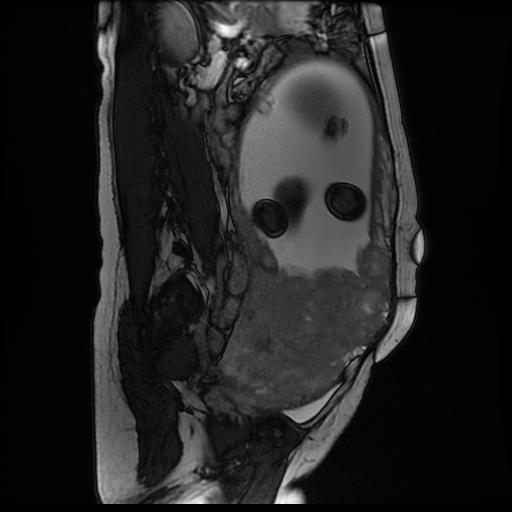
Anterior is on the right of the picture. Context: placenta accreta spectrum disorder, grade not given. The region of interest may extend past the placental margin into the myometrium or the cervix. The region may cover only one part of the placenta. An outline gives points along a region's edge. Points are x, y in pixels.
MRI of the pelvis in pregnancy, sagittal plane.
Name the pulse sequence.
BTFE (balanced gradient echo).
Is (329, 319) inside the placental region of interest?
Yes, it is inside.
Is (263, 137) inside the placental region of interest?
No, it is outside.
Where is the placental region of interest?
Placental region of interest: outline (232, 189) (236, 221) (250, 254) (251, 287) (225, 356) (224, 371) (270, 400) (291, 403) (316, 398) (383, 330) (390, 298) (390, 259) (376, 245) (365, 249) (356, 278) (344, 271) (319, 268) (313, 281) (303, 281) (295, 273) (264, 268).